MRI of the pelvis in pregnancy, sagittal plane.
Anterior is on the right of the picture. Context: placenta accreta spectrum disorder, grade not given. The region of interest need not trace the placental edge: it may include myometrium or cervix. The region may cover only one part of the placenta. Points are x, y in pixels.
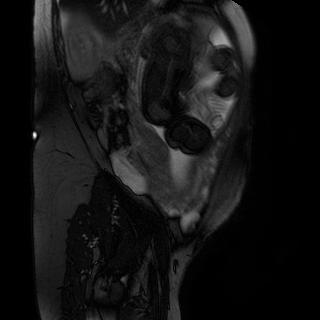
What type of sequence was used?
Balanced SSFP.
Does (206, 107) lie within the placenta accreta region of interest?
No.
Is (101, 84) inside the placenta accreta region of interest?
No, it is outside.
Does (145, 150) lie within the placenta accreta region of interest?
Yes, it is inside.